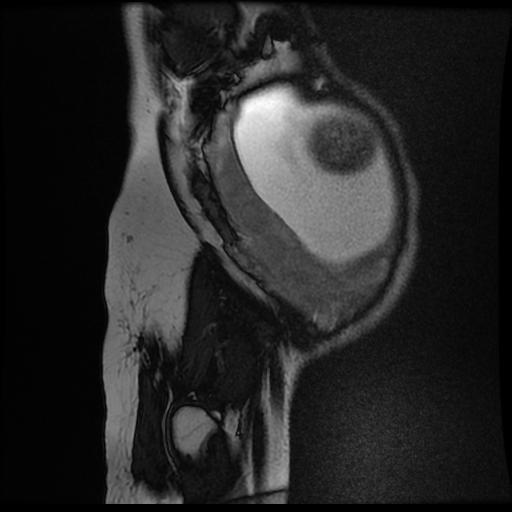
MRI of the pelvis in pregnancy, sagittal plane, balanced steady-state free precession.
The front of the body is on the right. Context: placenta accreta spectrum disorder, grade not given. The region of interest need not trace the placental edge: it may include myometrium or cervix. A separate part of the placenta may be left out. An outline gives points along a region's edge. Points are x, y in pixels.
The region of interest for placenta accreta takes up about 5% of the picture's area.
Region of interest for placenta accreta: outline 229,100 204,142 204,159 236,239 227,249 268,293 333,331 386,288 400,257 401,231 397,224 379,249 363,257 331,265 314,258 246,183 230,139.